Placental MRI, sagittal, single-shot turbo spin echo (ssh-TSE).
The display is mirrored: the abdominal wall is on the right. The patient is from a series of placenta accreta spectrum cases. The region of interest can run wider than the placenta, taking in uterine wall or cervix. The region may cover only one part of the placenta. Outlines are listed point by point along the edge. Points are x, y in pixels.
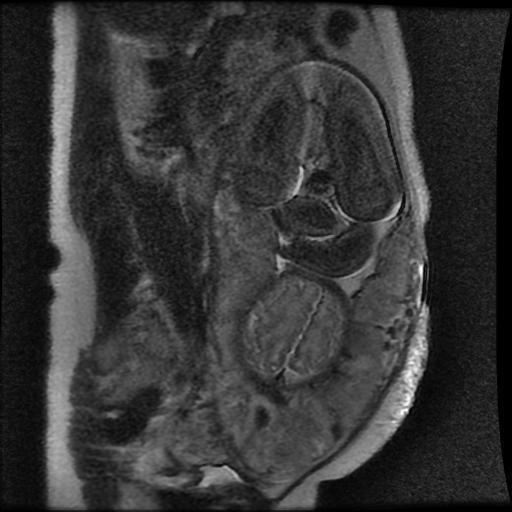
The region of interest for placenta accreta fills about 9% of the picture.
{"region of interest for placenta accreta": "outline (222, 191) (214, 216) (212, 373) (235, 457) (256, 479) (283, 477) (333, 442) (396, 348) (411, 297) (413, 216) (406, 203) (380, 243) (376, 275) (358, 301) (346, 366) (313, 394) (274, 402) (239, 370) (233, 328) (273, 265) (272, 223) (260, 204)"}